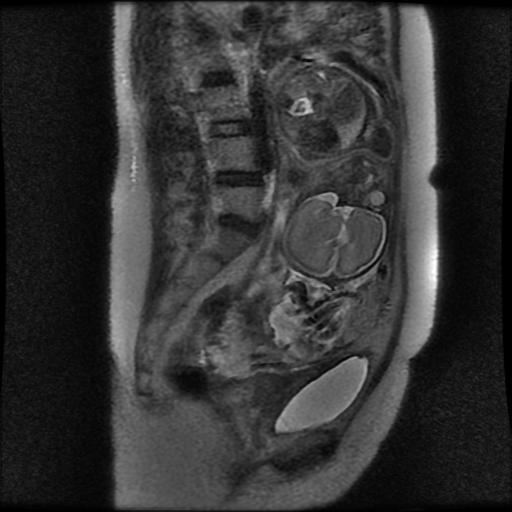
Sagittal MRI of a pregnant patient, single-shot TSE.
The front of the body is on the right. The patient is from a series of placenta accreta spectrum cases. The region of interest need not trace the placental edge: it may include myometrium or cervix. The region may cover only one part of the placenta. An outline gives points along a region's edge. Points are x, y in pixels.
Measurements: The placental region of interest takes up about 5% of the picture's area.
Position of the placental region of interest: outline 279,197 257,261 207,327 203,360 235,407 258,408 279,400 374,337 385,300 388,271 363,287 348,329 332,352 306,363 286,356 272,339 268,325 269,308 283,295 285,286.